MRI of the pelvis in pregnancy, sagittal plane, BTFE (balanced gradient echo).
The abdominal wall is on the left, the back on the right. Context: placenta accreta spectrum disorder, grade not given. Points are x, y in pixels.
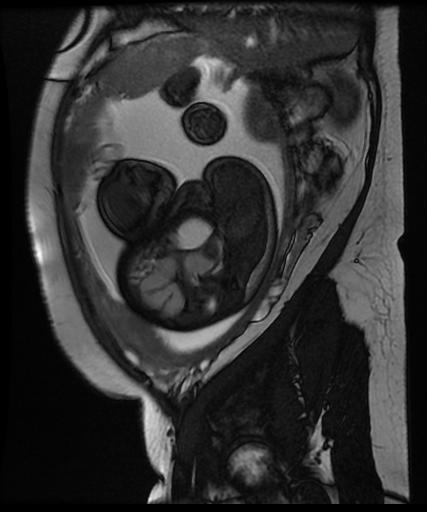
Position of the placenta: (153, 51) and (73, 153).
Position of the amniotic fluid: (150, 129).
Position of the fetal limb: (140, 231).
Position of the iliopsoas muscle: (241, 388).
Position of the subcutaneous fat: (381, 391).
Position of the gluteal muscle: (346, 423) and (354, 471).
Position of the hip or thigh muscle: (211, 462).